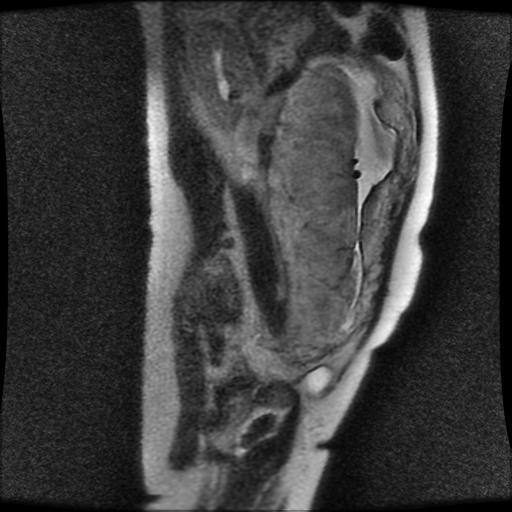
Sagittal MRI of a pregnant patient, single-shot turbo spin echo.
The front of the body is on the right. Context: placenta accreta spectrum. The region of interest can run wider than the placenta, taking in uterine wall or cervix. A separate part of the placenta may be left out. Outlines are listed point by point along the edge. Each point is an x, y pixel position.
{"placental region of interest": "outline (325, 63) (301, 79) (284, 102) (269, 165) (271, 223) (286, 267) (286, 301) (276, 337) (282, 359) (308, 359) (338, 343) (366, 315) (382, 284) (389, 241) (411, 175) (413, 120) (400, 85) (383, 66) (376, 72) (377, 99) (385, 122) (399, 134) (400, 155) (395, 169) (374, 189) (364, 208) (365, 280) (345, 330) (342, 321) (356, 279) (351, 266) (357, 196) (351, 161) (355, 111) (343, 73)"}
The region fills about 10% of the picture.